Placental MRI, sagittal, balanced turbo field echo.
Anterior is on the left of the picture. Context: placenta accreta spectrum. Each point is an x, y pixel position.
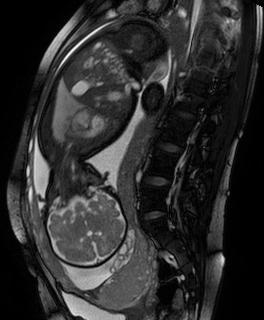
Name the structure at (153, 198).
Maternal vertebral body.
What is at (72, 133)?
Fetal trunk.
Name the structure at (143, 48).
Fetal limb.